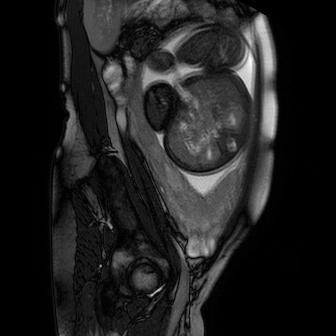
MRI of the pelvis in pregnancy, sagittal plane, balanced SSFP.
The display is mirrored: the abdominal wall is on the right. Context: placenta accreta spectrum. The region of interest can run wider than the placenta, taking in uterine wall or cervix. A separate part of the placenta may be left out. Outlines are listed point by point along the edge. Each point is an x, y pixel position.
Position of the region of interest for placenta accreta: outline 140,66 130,99 128,126 150,164 177,228 185,236 187,253 205,256 214,249 239,199 246,166 245,153 241,169 225,179 210,195 195,192 163,153 147,123 138,88.
The region takes up about 5% of the picture's area. From top to bottom the region covers roughly 55% of the picture.